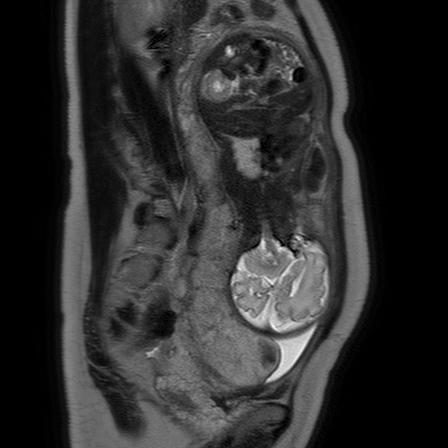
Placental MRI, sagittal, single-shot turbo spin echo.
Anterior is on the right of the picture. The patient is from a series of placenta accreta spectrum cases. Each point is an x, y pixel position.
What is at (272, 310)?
Fetal brain.
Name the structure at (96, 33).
Paraspinal muscle.
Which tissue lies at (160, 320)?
Rectum or sigmoid colon.
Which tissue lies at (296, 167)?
Fetal limb.
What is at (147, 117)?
Iliopsoas muscle.